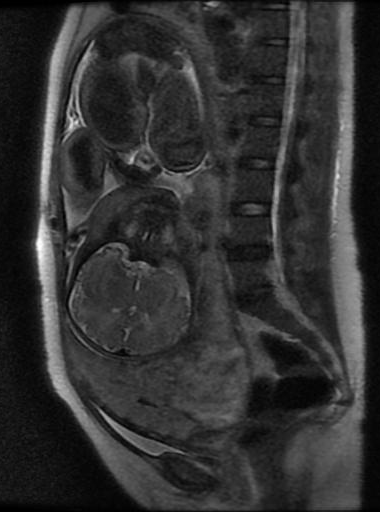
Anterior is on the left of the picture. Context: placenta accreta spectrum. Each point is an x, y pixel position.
Sagittal MRI of a pregnant patient, single-shot TSE.
Fetal trunk: (109, 108).
Maternal vertebral body: (250, 252).
Fetal brain: (96, 274) and (107, 334).
Placenta: (192, 351) and (132, 385).
Rectum or sigmoid colon: (303, 386).